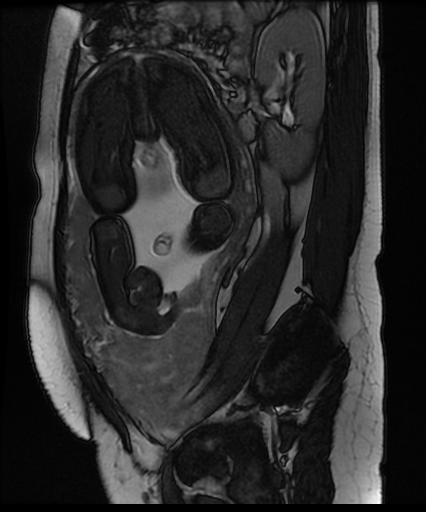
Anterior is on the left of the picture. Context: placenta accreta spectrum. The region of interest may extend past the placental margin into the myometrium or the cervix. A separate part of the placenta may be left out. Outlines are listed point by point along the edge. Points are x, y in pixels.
Sagittal MRI of the gravid uterus, balanced SSFP.
The region of interest for placenta accreta fills about 6% of the picture.
{"region of interest for placenta accreta": "outline 78,190 92,289 100,313 115,330 140,337 164,336 179,326 205,277 213,274 213,337 202,354 184,416 175,431 156,432 117,401 77,331 64,283 67,211 70,192"}